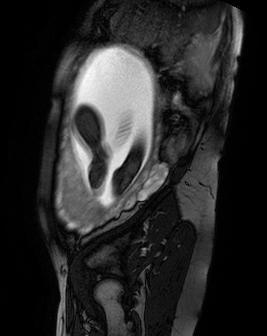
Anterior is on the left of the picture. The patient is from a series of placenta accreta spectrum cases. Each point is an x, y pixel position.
Placental MRI, sagittal, balanced SSFP.
Position of the maternal bowel: (137, 38) and (184, 65).
Position of the amniotic fluid: (101, 82) and (121, 124).
Position of the placenta: (77, 186) and (96, 215).
Position of the iliopsoas muscle: (162, 227).